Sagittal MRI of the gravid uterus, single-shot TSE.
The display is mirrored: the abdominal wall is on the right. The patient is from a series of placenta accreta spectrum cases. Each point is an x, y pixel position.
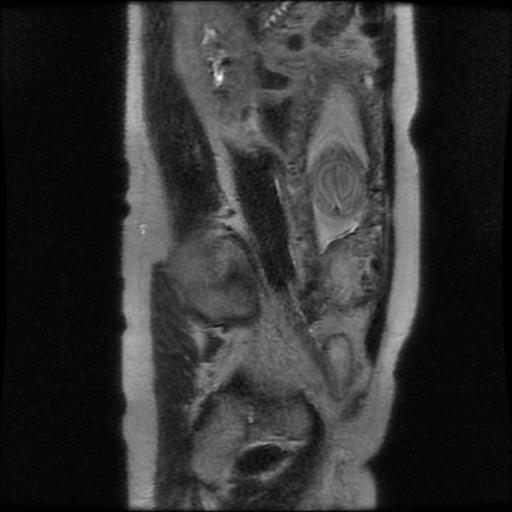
Position of the iliopsoas muscle: (254, 175) and (271, 257).
Position of the gluteal muscle: (177, 358) and (178, 437).
Position of the subcutaneous fat: (357, 445).
Position of the hip or thigh muscle: (294, 480).